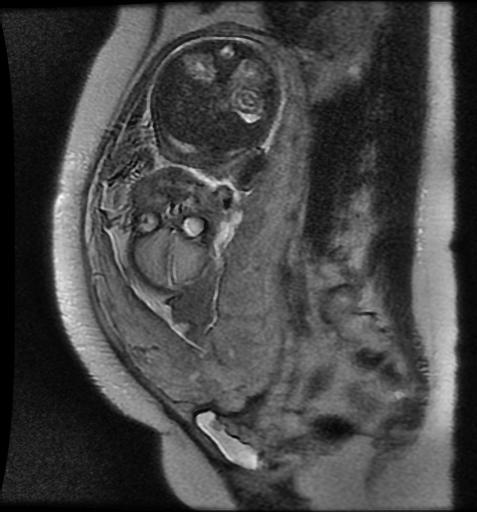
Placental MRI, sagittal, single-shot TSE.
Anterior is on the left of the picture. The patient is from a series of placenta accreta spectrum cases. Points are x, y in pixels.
Position of the subcutaneous fat: (109, 75), (396, 477) and (193, 477).
Position of the fetal brain: (166, 117).